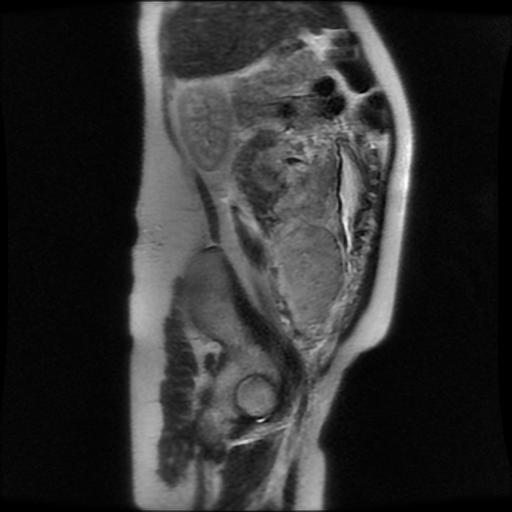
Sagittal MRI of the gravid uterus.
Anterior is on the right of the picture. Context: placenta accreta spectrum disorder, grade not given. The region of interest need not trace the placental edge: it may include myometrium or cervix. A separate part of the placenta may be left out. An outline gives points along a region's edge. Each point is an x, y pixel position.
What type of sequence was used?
Single-shot turbo spin echo.
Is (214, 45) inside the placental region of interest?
No.
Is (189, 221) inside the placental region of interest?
No, it lies outside the region.
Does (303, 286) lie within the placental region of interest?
Yes, it is inside.
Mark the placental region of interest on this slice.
Placental region of interest: outline 320,126 295,130 273,184 274,293 298,346 311,343 343,308 366,238 344,251 334,212 339,148 333,130.